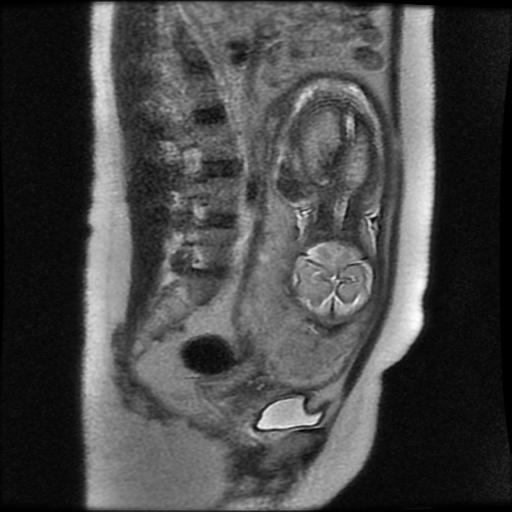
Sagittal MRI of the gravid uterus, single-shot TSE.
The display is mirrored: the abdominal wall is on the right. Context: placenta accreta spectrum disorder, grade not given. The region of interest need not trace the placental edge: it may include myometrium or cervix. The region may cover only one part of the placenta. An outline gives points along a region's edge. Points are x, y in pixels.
The placental region of interest spans about 45% of the picture's height.
Position of the placental region of interest: outline (264, 190) (255, 249) (236, 319) (242, 364) (223, 378) (196, 378) (198, 394) (232, 420) (271, 392) (311, 389) (329, 382) (354, 353) (376, 307) (328, 338) (316, 339) (307, 332) (282, 287) (296, 219) (287, 205).